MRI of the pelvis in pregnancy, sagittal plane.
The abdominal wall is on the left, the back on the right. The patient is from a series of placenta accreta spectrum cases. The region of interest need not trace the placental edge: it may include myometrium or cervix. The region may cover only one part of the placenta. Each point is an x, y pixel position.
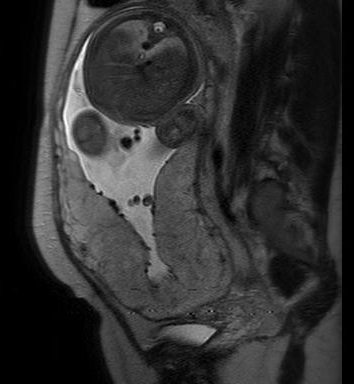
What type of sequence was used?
Single-shot fast spin echo.
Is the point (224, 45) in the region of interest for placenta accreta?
No, it is outside.
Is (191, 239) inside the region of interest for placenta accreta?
Yes.
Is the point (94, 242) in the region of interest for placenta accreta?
Yes.